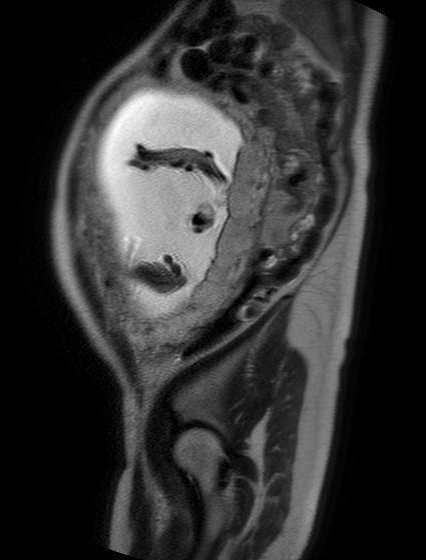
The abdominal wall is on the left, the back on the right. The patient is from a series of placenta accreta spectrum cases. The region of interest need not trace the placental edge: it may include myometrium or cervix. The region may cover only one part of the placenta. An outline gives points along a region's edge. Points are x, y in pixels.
Placental MRI, sagittal, single-shot turbo spin echo (ssh-TSE), slices from one side toward the other.
Image 1: placental region of interest, outline 259,130 269,149 267,187 234,303 183,339 157,348 135,345 125,331 129,320 162,319 190,311 195,286 205,279 217,238 229,218 229,190 238,158 245,141.
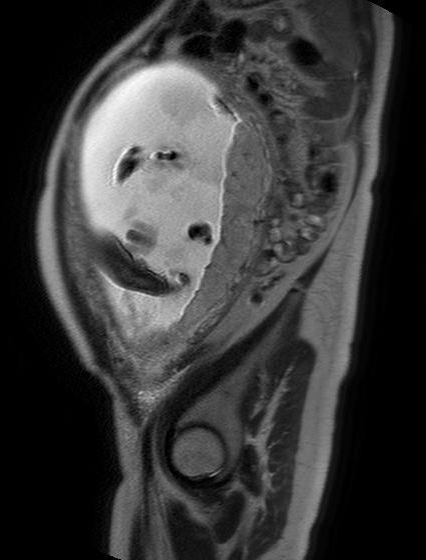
Image 2: region of interest, outline 242,121 258,127 274,179 252,268 235,299 189,354 160,380 140,383 114,370 111,346 128,345 169,329 182,319 195,297 223,235 228,153.
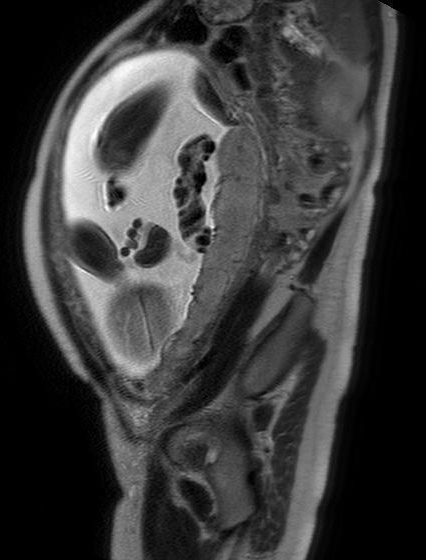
Image 3: region of interest, outline 235,125 254,125 264,149 265,186 250,248 229,297 178,383 158,402 139,401 121,390 118,379 144,379 152,374 161,364 171,334 185,330 200,271 218,230 223,133.
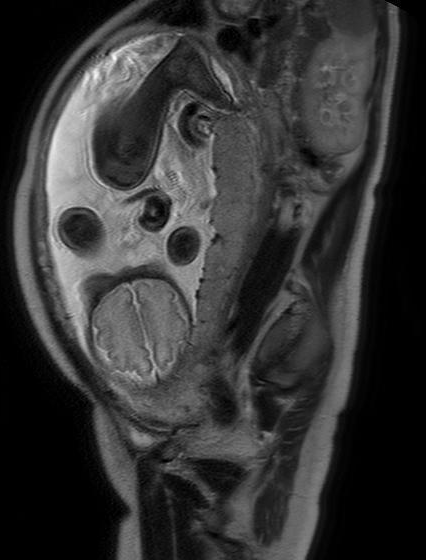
Image 4: region of interest, outline 237,115 266,125 272,158 267,208 232,289 220,369 205,385 203,417 187,424 157,423 128,407 117,390 143,394 165,387 192,348 199,318 197,286 205,253 219,235 212,218 219,199 215,129 222,119.
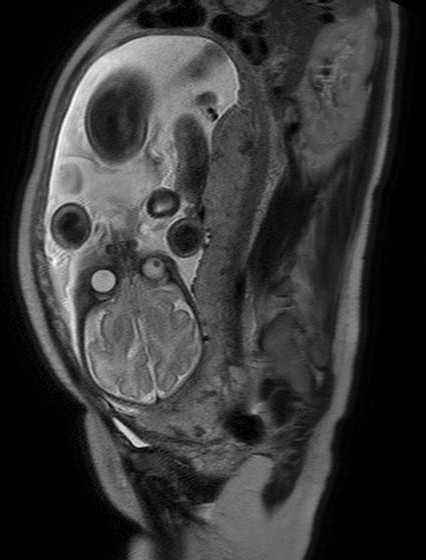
Image 5: region of interest, outline 240,103 261,116 268,134 266,165 230,297 228,344 247,393 220,416 222,436 198,445 147,433 123,416 145,418 164,409 204,374 207,334 195,293 195,276 210,233 204,193 214,123.
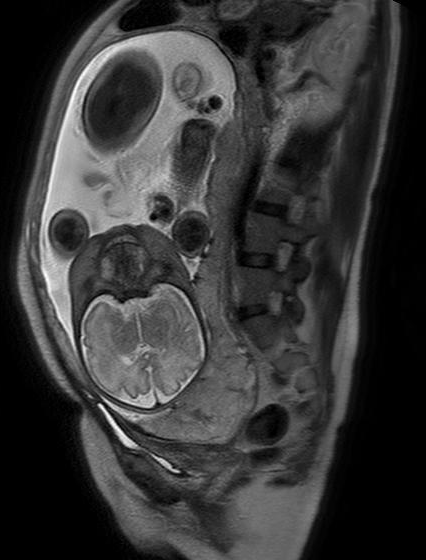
Image 6: region of interest, outline 32,258 41,276 47,299 51,304 52,314 61,327 80,374 89,390 101,402 88,391 72,371 60,350 49,326 34,281.
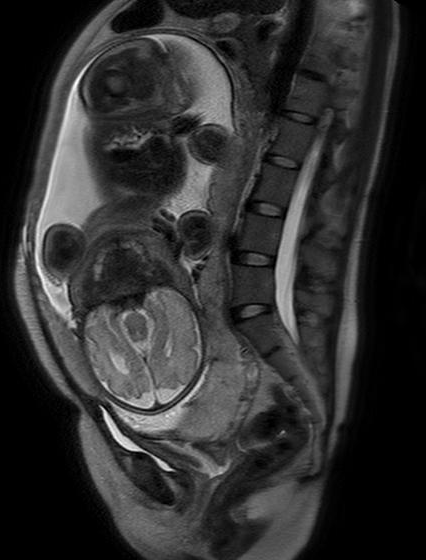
Image 7: region of interest, outline 236,134 245,159 244,181 223,268 229,314 257,362 257,387 236,430 236,459 208,477 173,464 137,440 72,378 39,306 39,285 73,337 91,382 111,412 136,432 173,430 210,368 211,336 201,275 213,246 214,175.
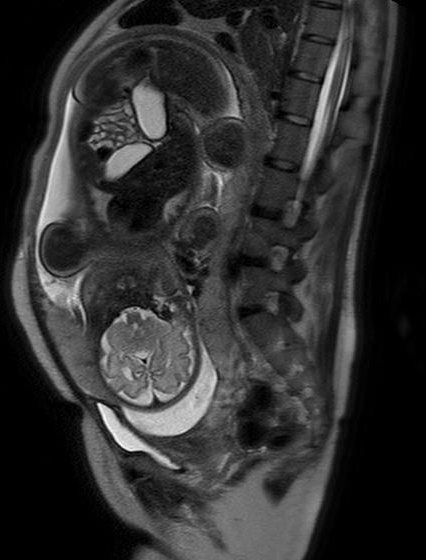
Image 8: region of interest, outline 47,304 63,310 78,322 105,387 118,405 85,390 75,379 58,354 44,322.
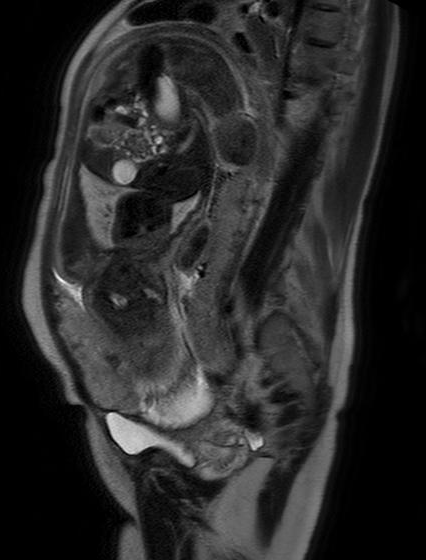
Image 9: region of interest, outline 53,280 109,341 121,378 135,396 139,419 118,409 101,409 86,395 78,366 58,342.
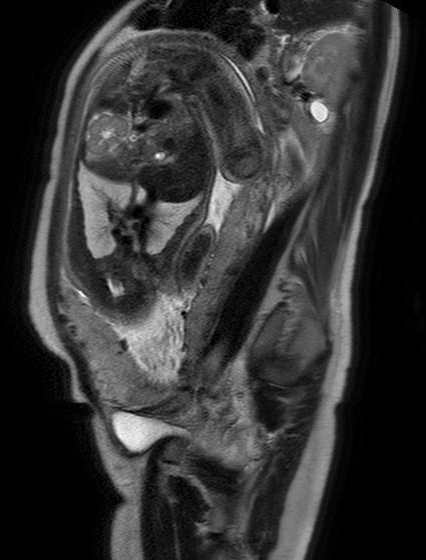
Image 10: region of interest, outline 255,188 267,192 265,216 221,300 211,332 199,353 191,397 161,415 112,406 99,394 65,328 59,303 60,284 109,325 148,379 182,388 188,369 186,331 191,307 199,287 213,269 235,200.
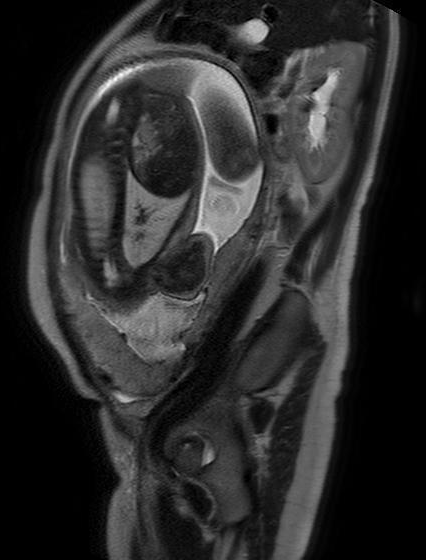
Image 11: region of interest, outline 258,227 249,259 186,368 167,387 156,395 128,393 99,372 78,343 66,314 58,281 58,262 85,285 85,303 98,312 135,358 146,363 173,365 187,348 187,336 203,307 222,247 238,233.
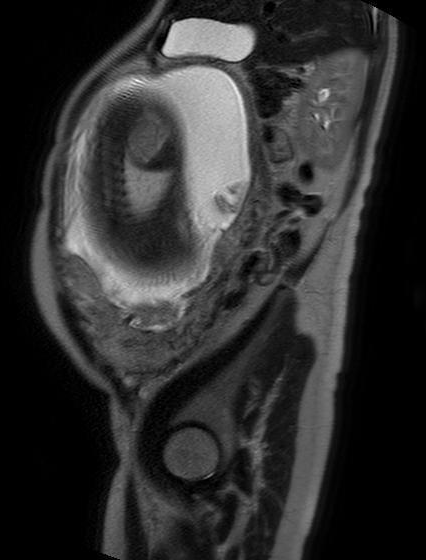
Image 12: region of interest, outline 250,215 244,239 218,291 211,324 197,343 171,367 158,371 121,368 104,357 88,337 64,279 69,257 89,271 102,298 134,328 166,332 180,327 208,283 213,252 222,239.